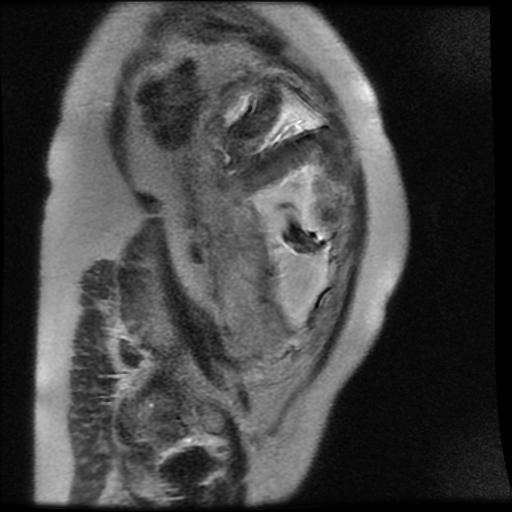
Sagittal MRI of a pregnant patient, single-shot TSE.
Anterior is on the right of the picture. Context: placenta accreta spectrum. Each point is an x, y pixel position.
Maternal bowel: (169, 105).
Subcutaneous fat: (87, 130), (103, 209), (384, 224) and (67, 257).
Placenta: (210, 239).
Femoral head: (184, 472).